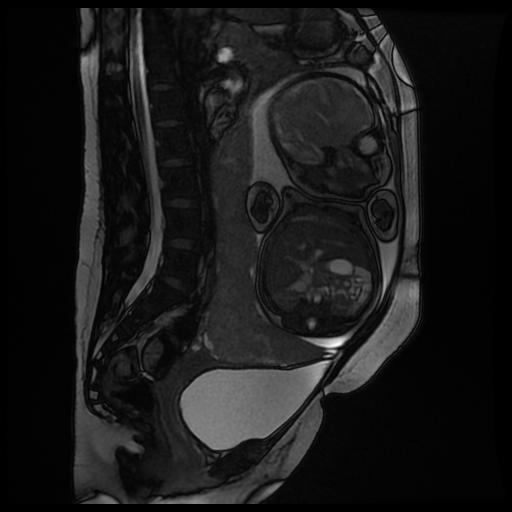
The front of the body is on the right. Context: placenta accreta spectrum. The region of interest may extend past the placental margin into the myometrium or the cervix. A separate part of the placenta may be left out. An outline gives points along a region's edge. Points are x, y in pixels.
Placental MRI, sagittal, BTFE (balanced gradient echo).
The region of interest for placenta accreta is at most about 25% as thick as it is long.
Region of interest for placenta accreta: outline 247,112 226,134 213,163 218,263 190,344 154,384 162,394 176,397 200,374 222,367 283,370 315,362 326,347 275,326 254,291 255,235 244,201 251,179.